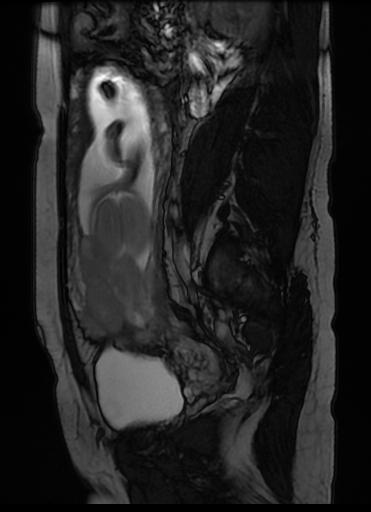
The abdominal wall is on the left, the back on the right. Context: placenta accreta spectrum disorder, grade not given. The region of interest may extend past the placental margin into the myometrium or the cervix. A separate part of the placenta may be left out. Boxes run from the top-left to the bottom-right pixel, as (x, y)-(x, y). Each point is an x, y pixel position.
Placental MRI, sagittal, BTFE (balanced gradient echo).
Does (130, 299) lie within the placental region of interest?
Yes.
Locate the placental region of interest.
Placental region of interest: box (70, 238)-(165, 344).